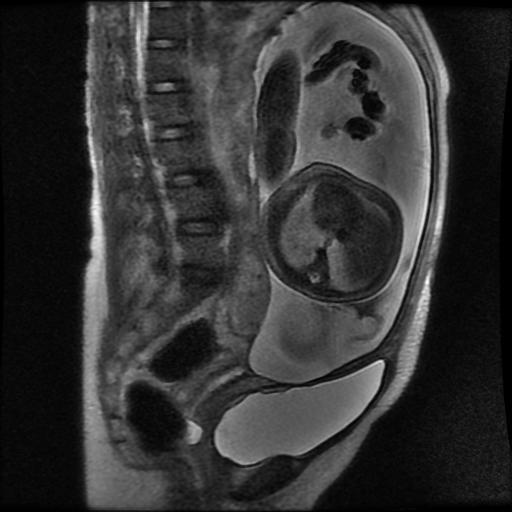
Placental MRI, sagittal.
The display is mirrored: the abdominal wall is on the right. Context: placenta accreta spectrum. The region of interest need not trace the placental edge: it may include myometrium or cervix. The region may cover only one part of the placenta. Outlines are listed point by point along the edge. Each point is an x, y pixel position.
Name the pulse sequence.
Single-shot turbo spin echo (ssh-TSE).
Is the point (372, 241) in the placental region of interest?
No, it is outside.
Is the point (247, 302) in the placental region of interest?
Yes.
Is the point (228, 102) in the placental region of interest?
Yes, it is inside.
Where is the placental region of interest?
Placental region of interest: outline 263,32 246,36 233,48 210,97 213,153 235,218 218,304 218,354 210,367 197,370 174,393 178,406 198,421 208,419 217,406 232,397 277,384 246,369 247,351 268,292 252,239 254,211 246,199 245,168 254,56 266,35.